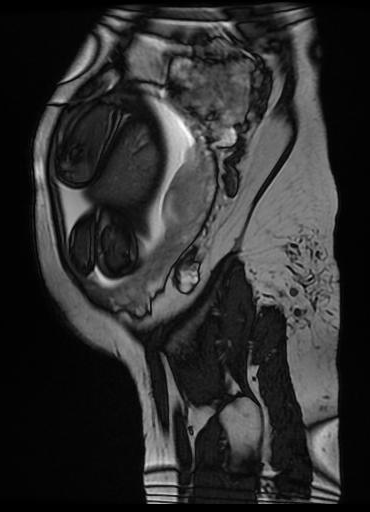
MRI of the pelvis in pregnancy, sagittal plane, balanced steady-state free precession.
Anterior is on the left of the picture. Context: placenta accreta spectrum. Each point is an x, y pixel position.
Position of the fetal limb: (99, 126).
Position of the placenta: (180, 189).
Position of the subcutaneous fat: (264, 257).
Position of the gluteal muscle: (276, 387).